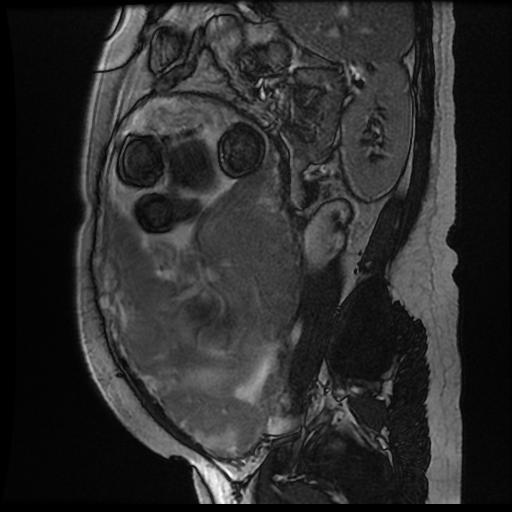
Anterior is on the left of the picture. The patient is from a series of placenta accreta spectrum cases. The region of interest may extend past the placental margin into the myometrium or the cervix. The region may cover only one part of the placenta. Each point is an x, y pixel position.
Placental MRI, sagittal, balanced steady-state free precession.
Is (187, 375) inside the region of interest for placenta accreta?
Yes.
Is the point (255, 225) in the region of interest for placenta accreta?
Yes.
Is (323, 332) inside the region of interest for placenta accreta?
No.